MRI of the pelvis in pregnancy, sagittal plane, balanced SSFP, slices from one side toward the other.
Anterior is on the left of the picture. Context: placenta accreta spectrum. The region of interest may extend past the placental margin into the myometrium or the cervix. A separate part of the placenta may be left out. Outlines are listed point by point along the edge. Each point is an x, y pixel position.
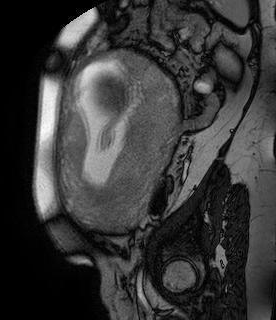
Image 1: region of interest for placenta accreta, outline (128, 48) (137, 49) (169, 70) (181, 102) (181, 126) (151, 194) (148, 213) (124, 234) (85, 226) (65, 210) (57, 182) (57, 136) (61, 109) (69, 107) (79, 117) (84, 135) (80, 176) (90, 186) (102, 188) (125, 144) (130, 116) (144, 100) (141, 88) (117, 55).
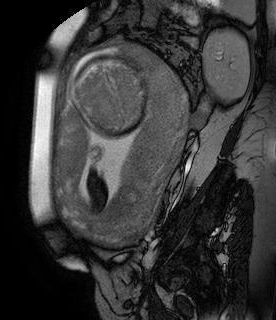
Image 2: region of interest, outline (133, 42) (168, 61) (183, 83) (189, 114) (183, 148) (149, 229) (131, 246) (106, 249) (84, 242) (65, 224) (54, 203) (56, 128) (69, 107) (86, 142) (76, 189) (97, 215) (117, 192) (125, 160) (149, 117) (148, 86) (142, 66) (121, 49).
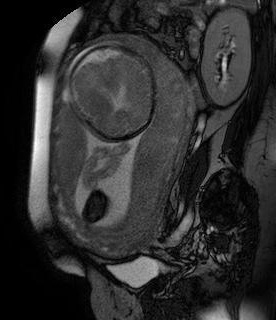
Image 3: region of interest, outline (129, 36) (147, 39) (169, 57) (189, 90) (194, 110) (182, 169) (171, 187) (158, 228) (142, 249) (122, 258) (107, 258) (77, 246) (52, 207) (52, 123) (66, 102) (84, 137) (86, 156) (74, 192) (75, 214) (95, 228) (121, 224) (130, 207) (135, 153) (156, 120) (158, 90) (151, 60) (123, 40).
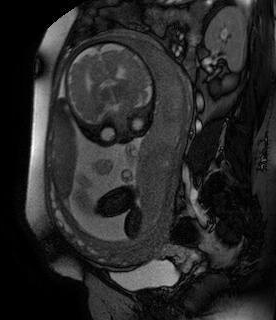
Image 4: region of interest, outline (107, 31) (136, 31) (158, 41) (181, 68) (192, 93) (193, 112) (178, 172) (175, 219) (168, 240) (156, 255) (131, 265) (112, 266) (82, 256) (55, 227) (47, 207) (45, 152) (56, 104) (71, 124) (74, 145) (64, 209) (86, 234) (96, 238) (121, 243) (139, 234) (142, 207) (138, 155) (142, 140) (156, 120) (158, 97) (148, 61) (128, 44) (102, 37).
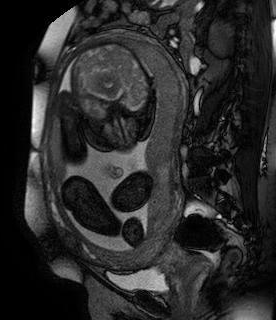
Image 5: region of interest, outline (122, 29) (143, 33) (157, 40) (170, 53) (187, 81) (186, 109) (178, 147) (183, 209) (171, 236) (177, 245) (188, 252) (184, 263) (177, 270) (165, 269) (157, 263) (134, 271) (111, 268) (86, 244) (113, 252) (132, 251) (144, 240) (149, 230) (148, 205) (156, 184) (147, 158) (147, 146) (156, 122) (156, 79) (148, 63) (132, 46) (123, 40) (106, 42) (108, 33).
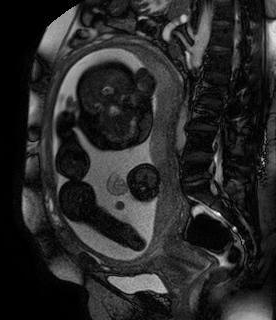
Image 6: region of interest, outline (129, 36) (150, 43) (164, 55) (179, 72) (184, 89) (175, 131) (176, 170) (187, 204) (183, 236) (213, 260) (213, 267) (203, 278) (188, 287) (174, 285) (151, 262) (160, 192) (151, 146) (158, 103) (157, 75) (135, 52) (112, 43).
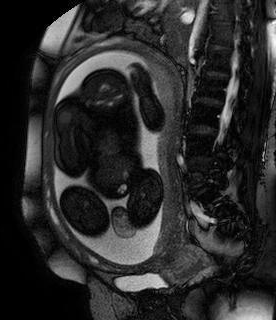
Image 7: region of interest, outline (148, 46) (163, 53) (181, 78) (181, 130) (176, 158) (184, 212) (183, 229) (186, 239) (201, 249) (209, 260) (207, 270) (194, 278) (183, 280) (168, 280) (159, 272) (154, 260) (164, 218) (159, 145) (166, 125) (166, 109) (156, 76) (144, 57).
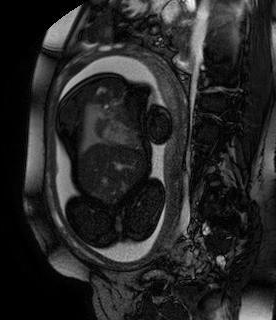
Image 8: region of interest, outline (142, 47) (160, 55) (173, 70) (186, 98) (189, 119) (181, 165) (181, 189) (176, 223) (167, 245) (156, 254) (154, 254) (153, 248) (159, 238) (164, 220) (166, 203) (164, 166) (168, 138) (173, 133) (173, 117) (159, 82) (153, 73) (141, 61) (126, 54).